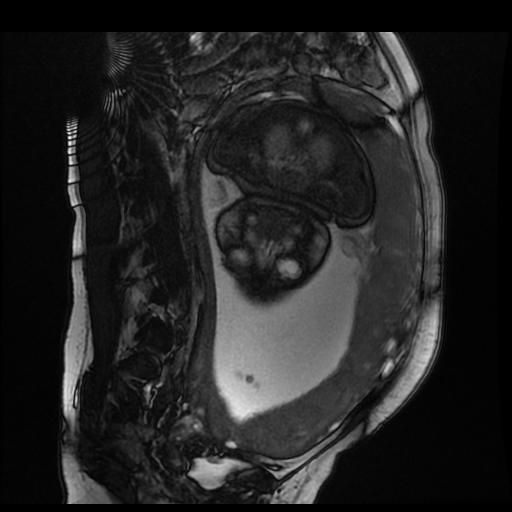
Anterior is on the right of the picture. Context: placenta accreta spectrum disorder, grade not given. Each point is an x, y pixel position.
Sagittal MRI of the gravid uterus, balanced SSFP.
Placenta: (389, 156) and (321, 396).
Maternal vertebral body: (163, 199) and (164, 249).
Amniotic fluid: (307, 326), (244, 348) and (241, 396).